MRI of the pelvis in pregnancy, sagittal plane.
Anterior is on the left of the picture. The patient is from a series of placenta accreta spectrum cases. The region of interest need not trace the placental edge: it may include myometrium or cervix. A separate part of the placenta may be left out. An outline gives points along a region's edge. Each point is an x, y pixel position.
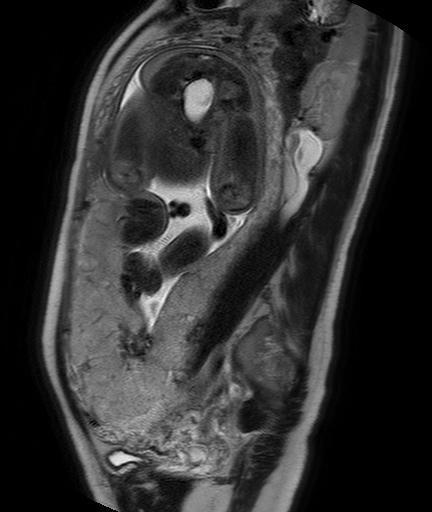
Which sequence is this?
Single-shot turbo spin echo (ssh-TSE).
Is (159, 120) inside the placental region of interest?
No, it is outside.
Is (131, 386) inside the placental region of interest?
Yes.
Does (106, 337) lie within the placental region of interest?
Yes.
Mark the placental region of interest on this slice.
Placental region of interest: outline (101, 177) (122, 199) (125, 235) (117, 281) (146, 337) (184, 274) (238, 227) (233, 259) (183, 359) (187, 385) (218, 438) (219, 454) (197, 469) (163, 464) (106, 438) (91, 427) (72, 386) (75, 258) (84, 209).